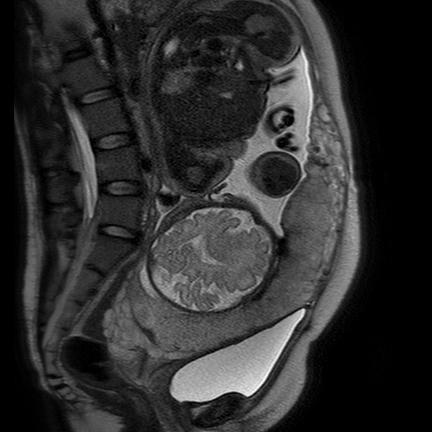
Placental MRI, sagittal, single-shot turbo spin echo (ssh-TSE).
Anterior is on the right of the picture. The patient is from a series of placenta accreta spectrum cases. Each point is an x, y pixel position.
Position of the amniotic fluid: (300, 93).
Position of the maternal vertebral body: (103, 116).
Position of the fetal brain: (164, 246).
Position of the placenta: (259, 311) and (202, 334).
Position of the rectum or sigmoid colon: (84, 358).
Position of the maternal bladder: (244, 370) and (204, 380).